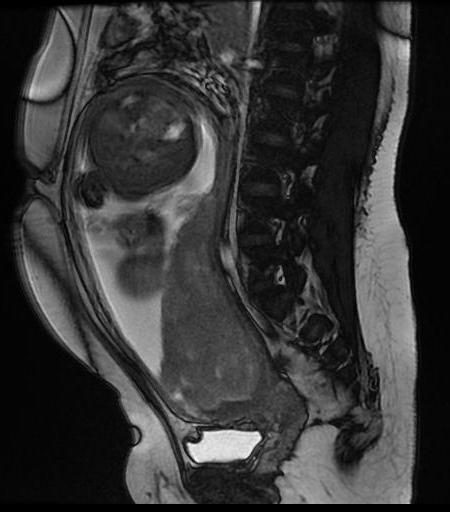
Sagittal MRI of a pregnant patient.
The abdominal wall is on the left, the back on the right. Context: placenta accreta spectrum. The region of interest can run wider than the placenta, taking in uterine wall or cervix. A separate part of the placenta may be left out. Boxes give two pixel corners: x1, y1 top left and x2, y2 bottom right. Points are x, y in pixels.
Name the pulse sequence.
Balanced turbo field echo.
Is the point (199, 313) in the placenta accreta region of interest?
Yes.
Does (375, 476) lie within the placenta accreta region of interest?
No, it lies outside the region.
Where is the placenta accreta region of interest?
Placenta accreta region of interest: box x1=160 y1=193 x2=270 y2=424.